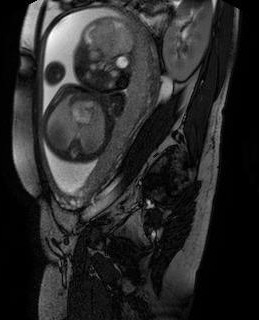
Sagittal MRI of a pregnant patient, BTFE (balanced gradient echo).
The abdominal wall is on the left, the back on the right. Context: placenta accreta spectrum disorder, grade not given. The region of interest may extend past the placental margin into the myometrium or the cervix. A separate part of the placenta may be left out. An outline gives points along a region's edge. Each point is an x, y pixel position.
The placental region of interest fills about 5% of the picture.
Position of the placental region of interest: outline 134,16 145,27 156,52 158,86 153,103 148,116 133,136 113,180 90,204 82,209 72,209 72,203 108,149 134,80.